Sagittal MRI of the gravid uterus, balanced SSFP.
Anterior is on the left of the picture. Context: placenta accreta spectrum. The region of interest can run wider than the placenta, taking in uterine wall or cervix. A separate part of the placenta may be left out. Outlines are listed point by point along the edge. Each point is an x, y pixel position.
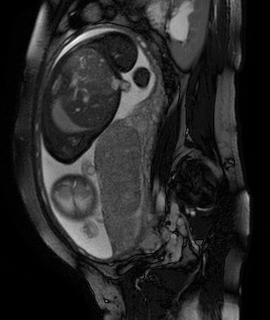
Region of interest for placenta accreta: outline (121, 120) (159, 124) (152, 165) (157, 230) (146, 236) (131, 255) (117, 258) (104, 221) (97, 145) (108, 128).
- The region takes up about 8% of the picture's area.
- It spans about 45% of the picture's height.